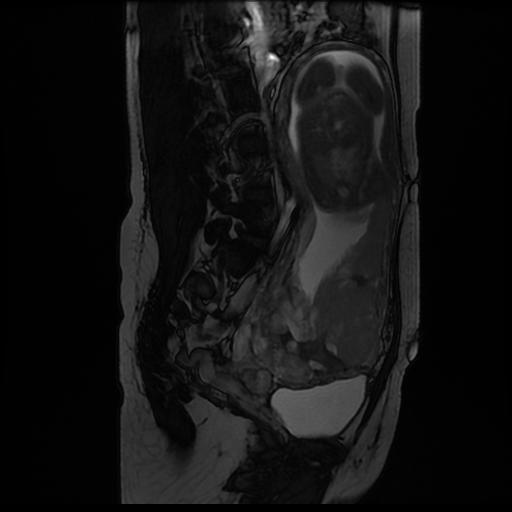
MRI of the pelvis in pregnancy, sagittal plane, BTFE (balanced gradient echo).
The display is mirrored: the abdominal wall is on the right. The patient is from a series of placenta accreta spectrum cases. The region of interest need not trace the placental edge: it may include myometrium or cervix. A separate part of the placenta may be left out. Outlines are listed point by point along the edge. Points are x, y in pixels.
Region of interest for placenta accreta: outline 400,189 389,191 379,201 363,235 324,278 309,303 299,291 295,267 313,230 312,204 303,198 292,203 265,275 235,334 231,373 248,392 268,395 285,387 295,391 323,386 332,380 369,374 380,364 382,326 399,233.
The region fills about 8% of the picture.